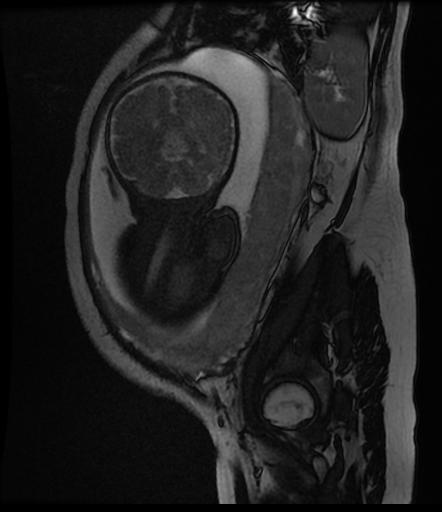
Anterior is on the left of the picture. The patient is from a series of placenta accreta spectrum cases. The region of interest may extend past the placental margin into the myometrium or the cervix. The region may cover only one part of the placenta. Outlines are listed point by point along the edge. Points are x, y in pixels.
MRI of the pelvis in pregnancy, sagittal plane, BTFE (balanced gradient echo).
{"placenta accreta region of interest": "outline 276,73 294,89 309,126 312,159 305,200 255,322 230,364 205,377 170,373 126,350 102,306 101,285 118,308 165,339 192,338 203,329 252,221 269,142 271,86"}
The region takes up about 7% of the picture's area.